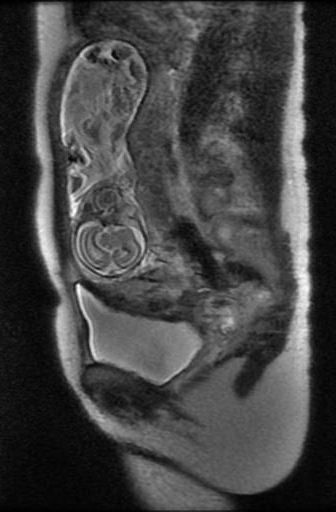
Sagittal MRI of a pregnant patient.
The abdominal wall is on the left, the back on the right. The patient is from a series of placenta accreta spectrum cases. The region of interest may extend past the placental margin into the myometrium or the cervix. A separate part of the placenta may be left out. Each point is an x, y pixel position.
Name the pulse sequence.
Single-shot fast spin echo.
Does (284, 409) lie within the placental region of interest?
No.
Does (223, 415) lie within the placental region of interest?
No.
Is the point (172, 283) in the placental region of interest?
Yes.